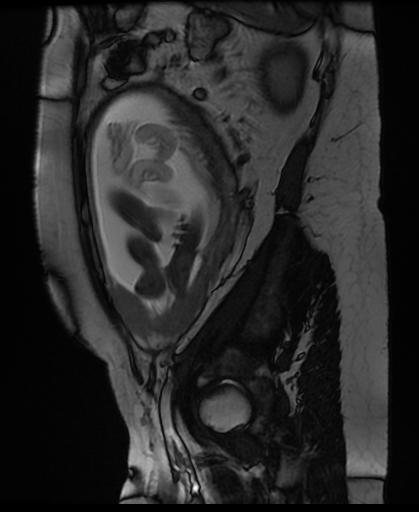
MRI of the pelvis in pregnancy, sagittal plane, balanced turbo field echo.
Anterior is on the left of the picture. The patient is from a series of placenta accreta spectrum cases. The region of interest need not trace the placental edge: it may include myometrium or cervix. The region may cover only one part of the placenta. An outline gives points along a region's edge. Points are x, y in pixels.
Placental region of interest: outline 231,209 236,213 233,248 216,272 198,316 173,344 160,349 141,347 121,321 111,290 117,284 132,295 152,322 168,313 197,279 209,241 225,224 225,211.
The region takes up about 2% of the picture's area. At its thickest the region measures about 20% of its long extent.